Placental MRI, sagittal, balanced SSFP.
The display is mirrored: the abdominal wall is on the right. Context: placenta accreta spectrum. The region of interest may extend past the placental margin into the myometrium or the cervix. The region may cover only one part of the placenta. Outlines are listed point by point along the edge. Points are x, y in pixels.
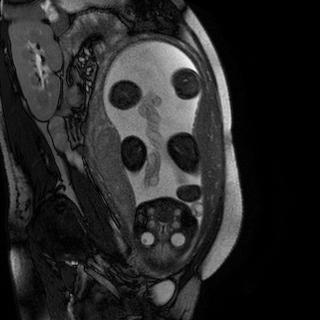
Position of the region of interest for placenta accreta: outline (97, 89) (88, 107) (85, 142) (87, 165) (132, 251) (130, 238) (134, 198) (121, 164) (118, 135) (104, 112).
The region spans about 50% of the picture's height.